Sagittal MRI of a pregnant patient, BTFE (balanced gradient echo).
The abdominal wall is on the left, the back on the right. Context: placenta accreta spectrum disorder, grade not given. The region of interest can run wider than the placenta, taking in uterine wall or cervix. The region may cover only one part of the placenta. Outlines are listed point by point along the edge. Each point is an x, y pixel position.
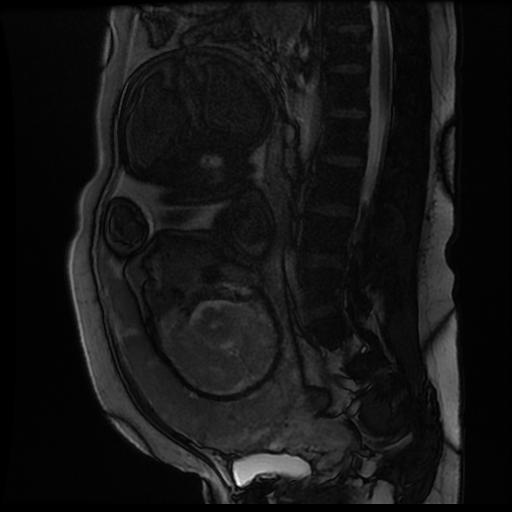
The placental region of interest takes up about 6% of the picture's area. From top to bottom the region covers roughly 40% of the picture.
{"placental region of interest": "outline (97, 255) (133, 293) (149, 345) (170, 372) (197, 397) (214, 403) (243, 401) (283, 370) (280, 310) (270, 278) (276, 260) (306, 391) (299, 411) (352, 429) (351, 435) (344, 444) (311, 455) (250, 452) (240, 456) (201, 443) (168, 425) (120, 357)"}